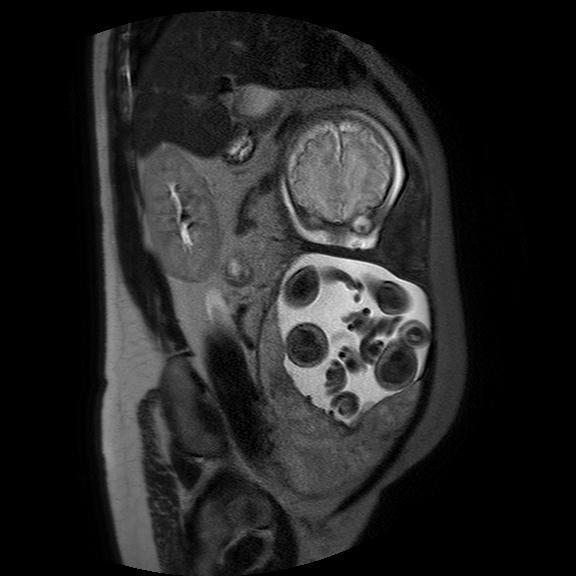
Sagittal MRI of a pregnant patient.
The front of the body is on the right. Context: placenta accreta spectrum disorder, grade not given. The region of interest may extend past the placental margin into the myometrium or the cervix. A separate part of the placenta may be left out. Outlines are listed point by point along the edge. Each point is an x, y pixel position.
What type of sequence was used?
Single-shot TSE.
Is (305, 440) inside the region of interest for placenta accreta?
Yes, it lies within the region.
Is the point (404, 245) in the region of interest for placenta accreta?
No.
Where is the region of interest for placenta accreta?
Region of interest for placenta accreta: outline (274, 302) (261, 331) (260, 377) (277, 434) (279, 473) (303, 496) (341, 488) (369, 471) (406, 427) (418, 405) (419, 380) (406, 392) (382, 399) (353, 424) (327, 421) (282, 373).